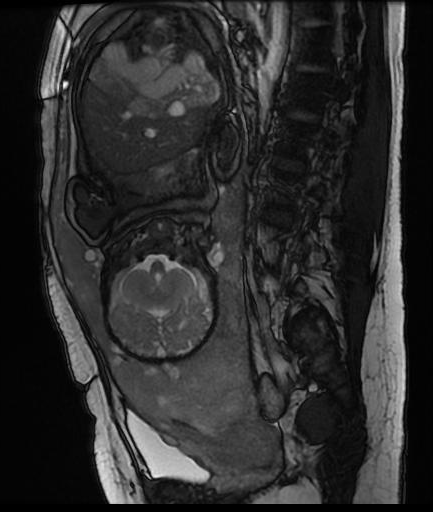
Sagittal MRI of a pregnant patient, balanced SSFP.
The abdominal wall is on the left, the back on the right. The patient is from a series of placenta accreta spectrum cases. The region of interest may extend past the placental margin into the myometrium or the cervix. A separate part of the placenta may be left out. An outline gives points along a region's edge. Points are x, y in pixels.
- The placenta accreta region of interest spans about 60% of the picture's height.
Placenta accreta region of interest: outline 68,167 60,191 62,205 70,230 98,273 97,293 106,337 117,353 160,365 192,358 214,332 219,213 226,192 241,177 239,287 258,399 264,418 277,428 275,455 269,465 251,471 213,470 163,441 155,428 127,406 102,350 69,294 59,259 52,209 57,176.